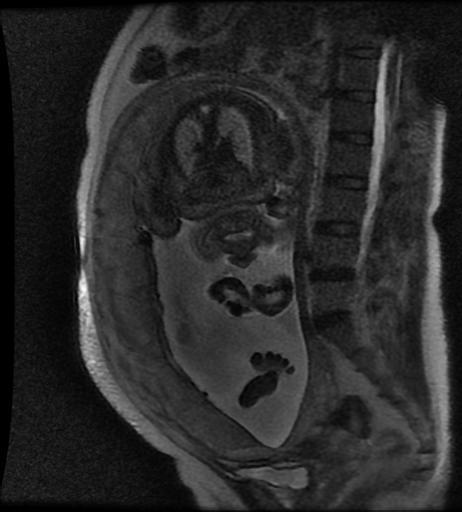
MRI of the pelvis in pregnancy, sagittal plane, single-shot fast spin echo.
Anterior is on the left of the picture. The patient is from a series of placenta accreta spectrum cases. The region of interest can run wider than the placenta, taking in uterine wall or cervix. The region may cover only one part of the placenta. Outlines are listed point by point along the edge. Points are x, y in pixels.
Region of interest for placenta accreta: outline 127,127 152,300 169,359 219,411 286,458 257,464 213,455 136,385 108,341 95,288 93,198 104,163.
The region takes up about 7% of the picture's area.